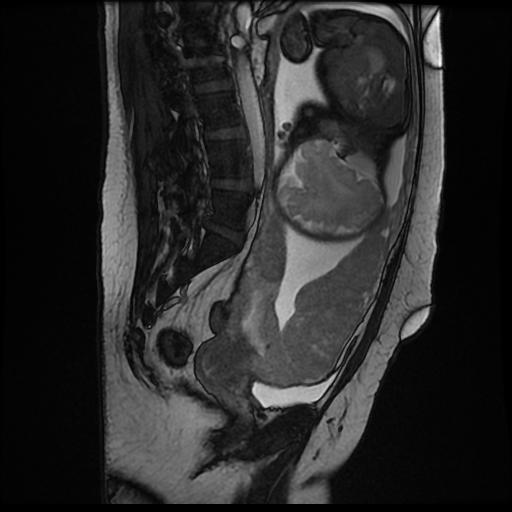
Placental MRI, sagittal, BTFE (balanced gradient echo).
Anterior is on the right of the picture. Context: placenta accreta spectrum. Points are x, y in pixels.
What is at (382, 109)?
Fetal trunk.
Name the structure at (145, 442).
Subcutaneous fat.
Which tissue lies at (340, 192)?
Fetal brain.
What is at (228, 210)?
Maternal vertebral body.
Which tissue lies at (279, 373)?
Placenta.